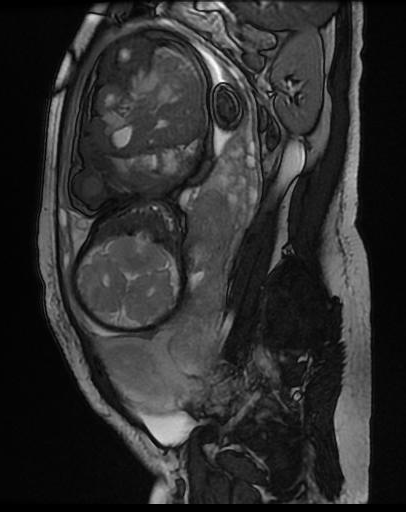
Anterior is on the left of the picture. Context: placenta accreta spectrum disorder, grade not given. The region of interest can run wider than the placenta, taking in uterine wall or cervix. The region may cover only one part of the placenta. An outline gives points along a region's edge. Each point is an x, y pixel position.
Sagittal MRI of the gravid uterus, balanced turbo field echo.
Placenta accreta region of interest: outline 246,160 258,163 258,199 233,252 222,332 205,375 182,408 155,412 134,404 112,380 92,336 151,340 182,320 198,195 215,174.
- The region fills about 7% of the picture.